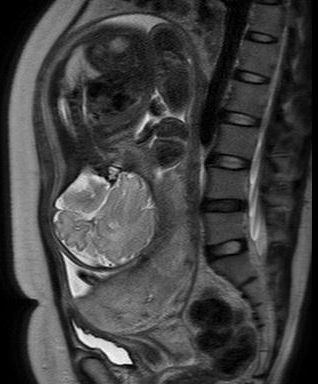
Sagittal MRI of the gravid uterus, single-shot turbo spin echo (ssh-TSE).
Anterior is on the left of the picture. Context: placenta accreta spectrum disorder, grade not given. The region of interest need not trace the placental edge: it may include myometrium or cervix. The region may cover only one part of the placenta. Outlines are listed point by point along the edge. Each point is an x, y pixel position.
The region of interest for placenta accreta takes up about 10% of the picture's area. It is at most about 35% as thick as it is long.
Position of the region of interest for placenta accreta: outline 189,160 189,211 197,261 180,318 193,339 195,354 152,368 120,340 92,329 71,302 157,250 167,221 160,178.